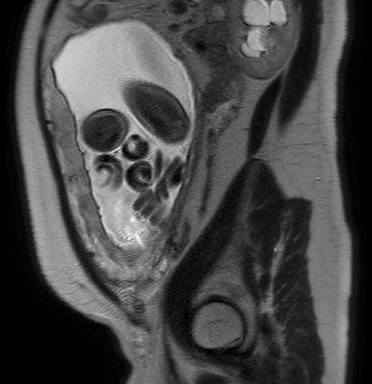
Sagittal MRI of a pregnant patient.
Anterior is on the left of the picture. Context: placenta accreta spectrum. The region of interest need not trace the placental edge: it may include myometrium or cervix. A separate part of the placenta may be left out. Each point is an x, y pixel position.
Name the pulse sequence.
Single-shot fast spin echo.
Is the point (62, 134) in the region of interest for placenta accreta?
Yes, it lies within the region.
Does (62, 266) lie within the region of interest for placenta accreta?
No, it is outside.